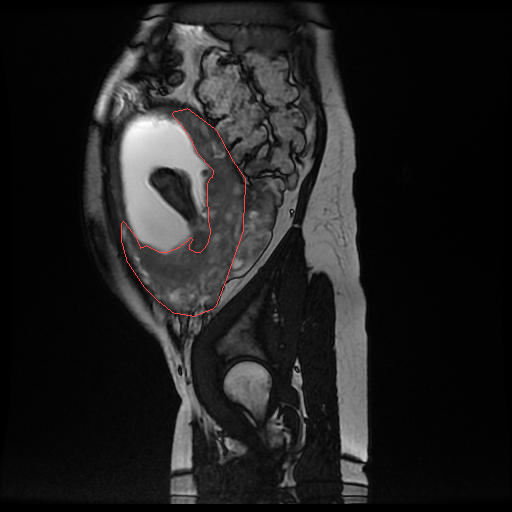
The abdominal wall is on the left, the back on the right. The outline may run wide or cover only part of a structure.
MRI of the pelvis in pregnancy, sagittal plane, balanced turbo field echo, with an outline drawn in.
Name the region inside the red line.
The placenta accreta region of interest. It takes up about 4% of the picture's area. At its thickest the region measures about 30% of its long extent.